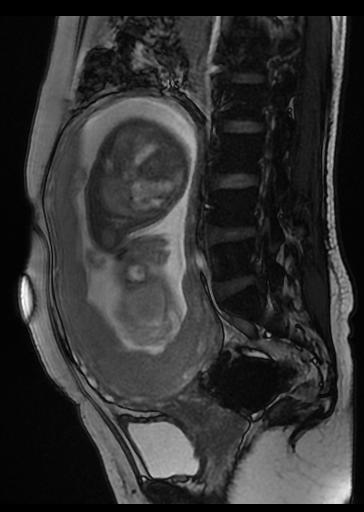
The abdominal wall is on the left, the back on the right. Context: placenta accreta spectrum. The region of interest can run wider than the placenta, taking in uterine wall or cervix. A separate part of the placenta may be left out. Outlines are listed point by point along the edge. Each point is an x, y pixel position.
Sagittal MRI of a pregnant patient, BTFE (balanced gradient echo).
Region of interest for placenta accreta: outline 72,123 78,131 78,154 70,192 87,307 106,323 122,347 153,358 175,340 181,328 187,308 182,287 192,253 221,325 219,353 178,402 162,409 132,410 106,401 78,370 60,321 43,200 54,154.
From top to bottom the region covers roughly 55% of the picture.